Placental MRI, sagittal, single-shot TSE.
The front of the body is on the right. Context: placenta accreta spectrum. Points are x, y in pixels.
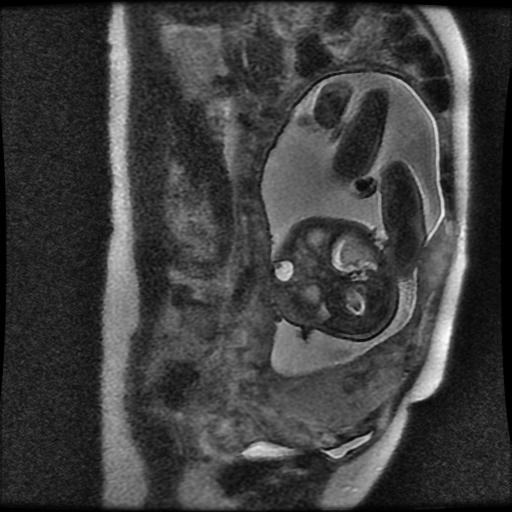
Amniotic fluid: (296, 141), (414, 149) and (319, 347).
Fetal limb: (353, 158) and (402, 207).
Placenta: (340, 416).
Gluteal muscle: (165, 463).